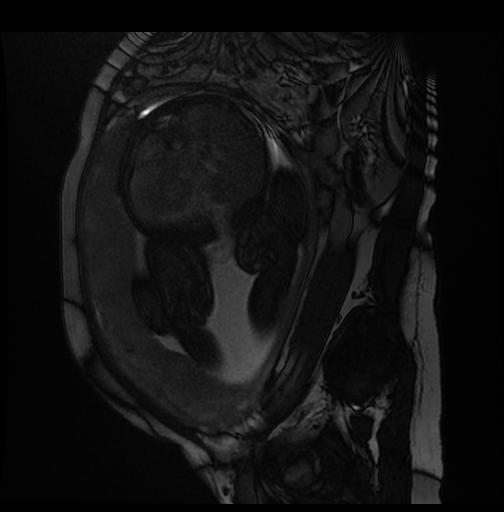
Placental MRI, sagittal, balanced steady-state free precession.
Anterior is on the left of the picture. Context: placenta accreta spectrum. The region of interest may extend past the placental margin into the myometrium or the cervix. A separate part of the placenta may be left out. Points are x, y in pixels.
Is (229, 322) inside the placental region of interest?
No, it is outside.
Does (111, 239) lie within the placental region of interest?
Yes, it lies within the region.